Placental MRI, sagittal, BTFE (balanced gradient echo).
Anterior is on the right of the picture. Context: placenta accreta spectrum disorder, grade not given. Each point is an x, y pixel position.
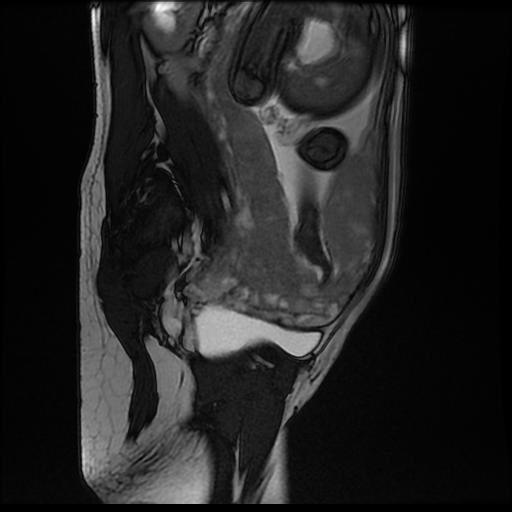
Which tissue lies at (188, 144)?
Iliopsoas muscle.
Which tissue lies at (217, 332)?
Maternal bladder.
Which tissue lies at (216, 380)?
Pubic bone.
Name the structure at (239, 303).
Myometrium.
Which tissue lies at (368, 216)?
Placenta.